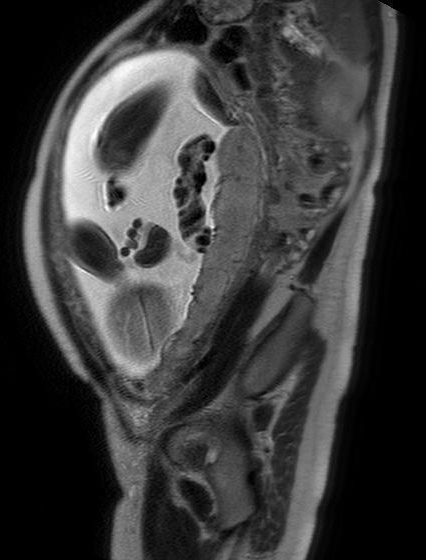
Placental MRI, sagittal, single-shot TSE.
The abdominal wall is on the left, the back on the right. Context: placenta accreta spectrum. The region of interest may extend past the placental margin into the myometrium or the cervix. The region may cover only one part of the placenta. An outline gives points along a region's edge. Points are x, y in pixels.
Position of the region of interest for placenta accreta: outline 235,125 254,125 264,149 265,186 250,248 229,297 178,383 158,402 139,401 121,390 118,379 144,379 152,374 161,364 171,334 185,330 200,271 218,230 223,133.
Measurements: The region is at most about 15% as thick as it is long.